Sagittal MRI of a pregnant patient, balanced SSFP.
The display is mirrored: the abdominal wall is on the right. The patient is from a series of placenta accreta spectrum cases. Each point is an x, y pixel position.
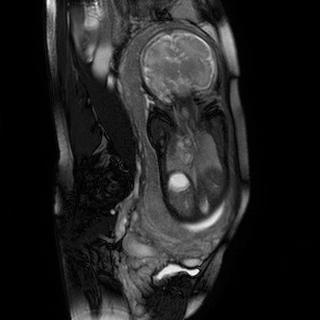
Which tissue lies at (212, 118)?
Fetal limb.
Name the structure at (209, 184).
Fetal trunk.
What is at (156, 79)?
Fetal brain.
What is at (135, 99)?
Placenta.